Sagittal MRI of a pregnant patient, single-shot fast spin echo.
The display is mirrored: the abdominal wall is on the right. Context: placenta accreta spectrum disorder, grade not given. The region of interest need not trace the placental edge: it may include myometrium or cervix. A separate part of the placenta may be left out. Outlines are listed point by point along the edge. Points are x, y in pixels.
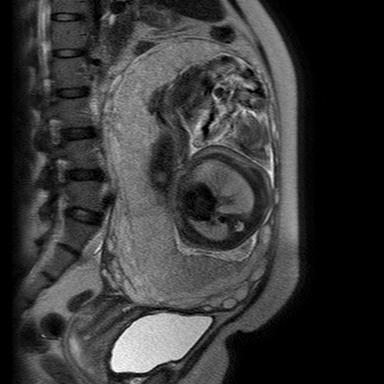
{"placental region of interest": "outline 200,39 156,45 134,59 110,86 104,120 117,203 102,259 105,284 69,322 66,344 74,362 90,363 129,320 149,312 236,307 255,289 271,257 275,204 248,260 189,257 178,250 169,216 143,184 143,159 154,124 149,104 195,59 221,46"}
The region takes up about 15% of the picture's area. It spans about 85% of the picture's height.